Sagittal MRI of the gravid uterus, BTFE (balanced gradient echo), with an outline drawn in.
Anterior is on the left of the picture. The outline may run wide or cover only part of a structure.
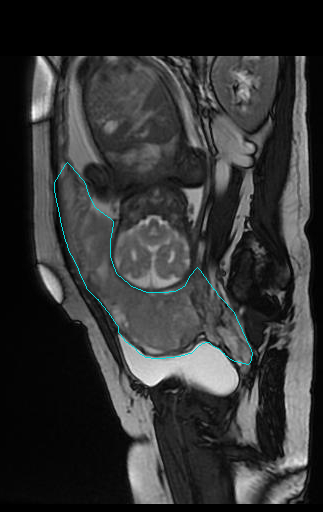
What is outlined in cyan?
The region of interest for placenta accreta. It spans about 40% of the picture's height. It takes up about 7% of the picture's area.